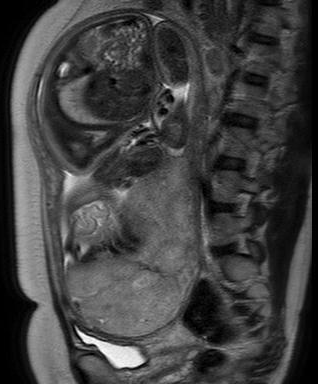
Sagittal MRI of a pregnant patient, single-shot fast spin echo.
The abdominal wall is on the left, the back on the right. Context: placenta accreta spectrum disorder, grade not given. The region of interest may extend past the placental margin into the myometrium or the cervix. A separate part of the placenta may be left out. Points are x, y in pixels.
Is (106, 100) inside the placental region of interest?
No, it is outside.
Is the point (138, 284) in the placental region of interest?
Yes, it is inside.
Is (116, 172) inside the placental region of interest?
No, it is outside.